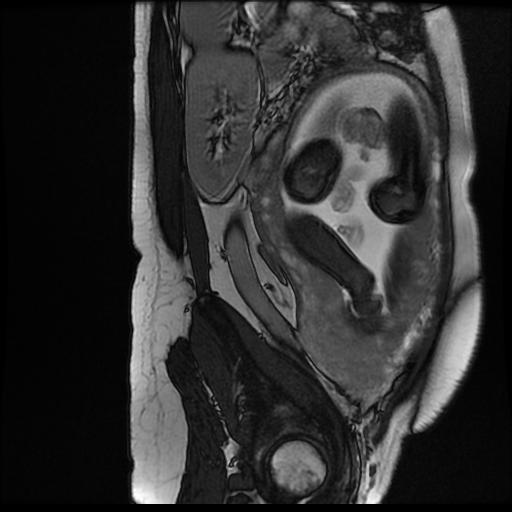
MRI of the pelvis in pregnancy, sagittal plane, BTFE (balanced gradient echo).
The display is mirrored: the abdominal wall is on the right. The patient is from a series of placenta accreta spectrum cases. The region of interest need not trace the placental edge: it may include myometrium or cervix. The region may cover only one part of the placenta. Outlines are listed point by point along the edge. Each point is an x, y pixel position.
From top to bottom the region of interest for placenta accreta covers roughly 45% of the picture. It fills about 6% of the picture.
Region of interest for placenta accreta: outline 432,179 423,215 407,229 396,248 390,283 392,314 385,326 372,334 353,326 339,292 292,249 268,188 263,219 274,250 293,276 299,342 319,369 361,400 380,394 399,372 433,310 441,229.